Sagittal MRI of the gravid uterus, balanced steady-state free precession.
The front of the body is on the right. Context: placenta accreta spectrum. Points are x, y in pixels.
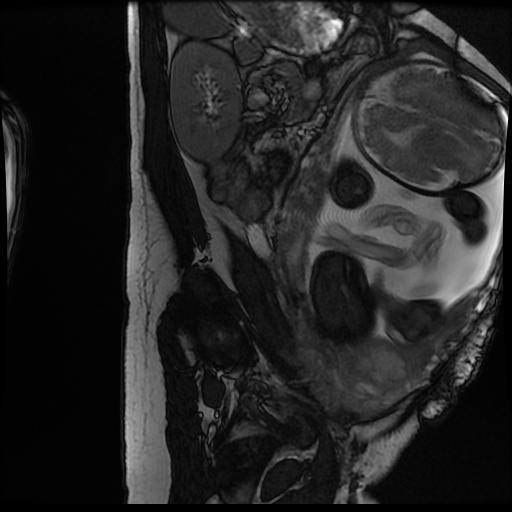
Position of the fetal brain: (453, 122).
Position of the maternal bowel: (225, 171).
Position of the paraspinal muscle: (185, 224).
Position of the iliopsoas muscle: (249, 273) and (262, 327).
Position of the subcutaneous fat: (157, 279).
Position of the hip bone: (203, 305).
Position of the myometrium: (294, 305).
Position of the placenta: (385, 362).